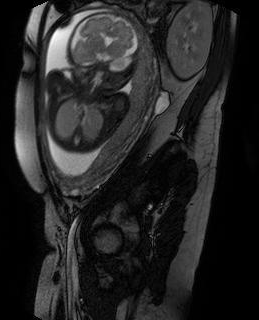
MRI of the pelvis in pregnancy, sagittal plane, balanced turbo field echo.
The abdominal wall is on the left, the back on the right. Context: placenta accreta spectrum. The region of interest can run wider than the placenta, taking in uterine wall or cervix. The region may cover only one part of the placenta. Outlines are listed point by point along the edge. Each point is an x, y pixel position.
Position of the placenta accreta region of interest: outline 142,25 156,57 159,78 147,123 125,158 99,188 83,199 69,199 61,195 56,187 51,167 65,178 77,178 87,173 127,116 133,102 131,94 140,60.
The region spans about 55% of the picture's height. It takes up about 5% of the picture's area.